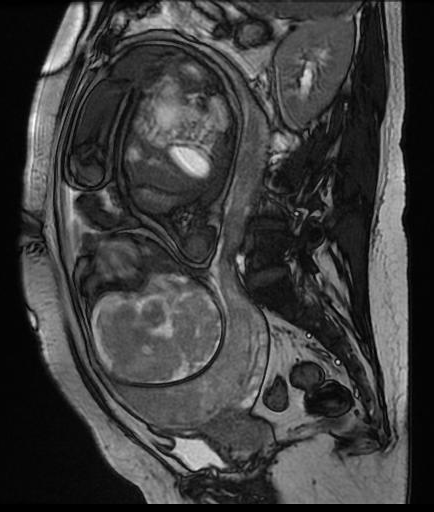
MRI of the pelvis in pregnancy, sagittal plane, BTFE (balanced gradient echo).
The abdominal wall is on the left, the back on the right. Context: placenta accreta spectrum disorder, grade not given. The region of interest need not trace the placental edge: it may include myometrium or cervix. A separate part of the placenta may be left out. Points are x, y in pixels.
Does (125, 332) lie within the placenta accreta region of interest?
No.
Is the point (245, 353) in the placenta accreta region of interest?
Yes.
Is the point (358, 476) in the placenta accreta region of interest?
No, it is outside.